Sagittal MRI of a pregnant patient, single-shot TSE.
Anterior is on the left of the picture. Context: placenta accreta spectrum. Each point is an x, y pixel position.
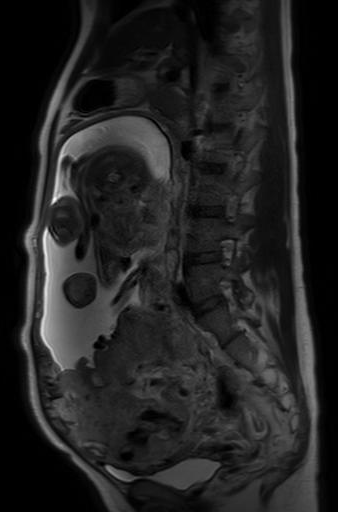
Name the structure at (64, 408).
Placenta.
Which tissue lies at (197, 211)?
Maternal vertebral body.
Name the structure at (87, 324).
Amniotic fluid.
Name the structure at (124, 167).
Fetal trunk.
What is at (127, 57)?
Maternal liver.